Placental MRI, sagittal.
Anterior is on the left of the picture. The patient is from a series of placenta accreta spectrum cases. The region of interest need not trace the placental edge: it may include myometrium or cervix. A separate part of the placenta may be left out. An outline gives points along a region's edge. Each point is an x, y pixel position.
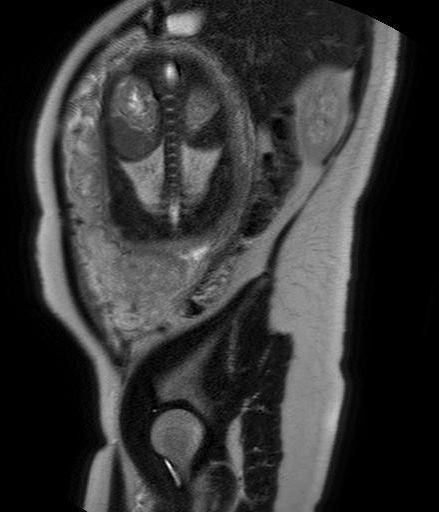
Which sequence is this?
Single-shot fast spin echo.
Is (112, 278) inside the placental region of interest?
Yes, it is inside.
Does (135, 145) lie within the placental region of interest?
No.
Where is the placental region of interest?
Placental region of interest: outline 89,125 98,155 104,232 109,243 129,255 169,254 189,261 206,257 193,291 176,316 154,330 134,335 112,330 80,276 66,212 62,140.